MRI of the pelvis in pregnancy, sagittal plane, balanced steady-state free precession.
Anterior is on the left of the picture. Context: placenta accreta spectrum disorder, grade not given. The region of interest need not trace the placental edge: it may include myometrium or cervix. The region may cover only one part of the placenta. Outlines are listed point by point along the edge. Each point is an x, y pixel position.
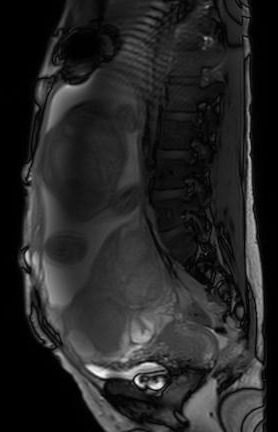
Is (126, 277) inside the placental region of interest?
Yes, it lies within the region.
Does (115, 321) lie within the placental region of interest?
Yes, it is inside.
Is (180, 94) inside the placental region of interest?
No, it is outside.
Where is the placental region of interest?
Placental region of interest: outline 141,207 184,319 203,327 215,341 206,362 148,360 128,368 84,363 46,314 44,305 68,305 112,229.